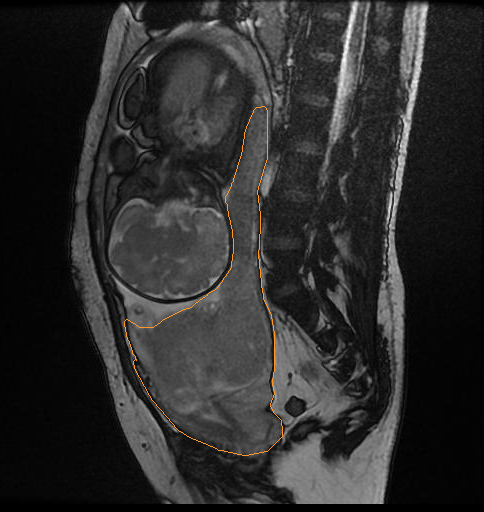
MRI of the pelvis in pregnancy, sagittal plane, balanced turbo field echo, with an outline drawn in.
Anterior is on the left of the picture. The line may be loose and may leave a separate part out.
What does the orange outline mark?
The placental region of interest. It fills about 9% of the picture. From top to bottom the region covers roughly 65% of the picture.